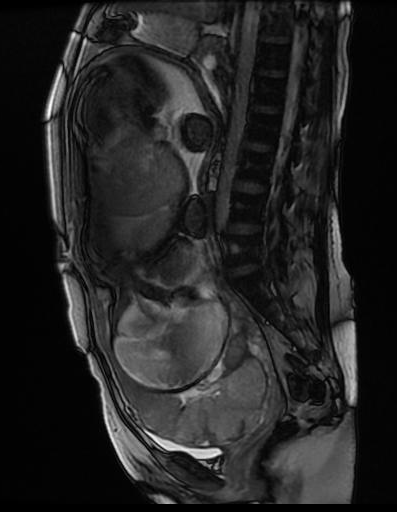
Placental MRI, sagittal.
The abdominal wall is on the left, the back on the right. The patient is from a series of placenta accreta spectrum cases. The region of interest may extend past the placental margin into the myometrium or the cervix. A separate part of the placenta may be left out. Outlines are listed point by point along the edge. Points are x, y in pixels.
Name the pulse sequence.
Balanced SSFP.
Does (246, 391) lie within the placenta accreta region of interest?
Yes, it is inside.
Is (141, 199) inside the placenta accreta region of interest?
No, it lies outside the region.
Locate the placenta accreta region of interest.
Placenta accreta region of interest: outline 229,286 254,313 287,397 285,410 267,438 250,446 200,448 159,438 125,411 94,337 94,293 121,372 152,393 183,402 219,395 222,355 233,329.